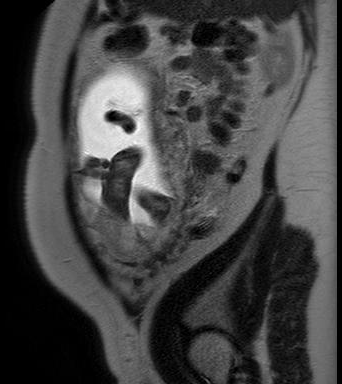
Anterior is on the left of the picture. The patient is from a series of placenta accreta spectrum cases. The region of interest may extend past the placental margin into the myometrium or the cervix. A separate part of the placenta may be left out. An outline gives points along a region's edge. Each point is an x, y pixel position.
Placental MRI, sagittal, single-shot turbo spin echo (ssh-TSE).
- The placenta accreta region of interest spans about 50% of the picture's height.
- It fills about 5% of the picture.
Position of the placenta accreta region of interest: outline (158, 87) (170, 101) (189, 157) (184, 218) (169, 251) (155, 266) (136, 274) (115, 271) (85, 229) (79, 189) (110, 217) (124, 222) (160, 229) (171, 220) (175, 210) (171, 166) (155, 126).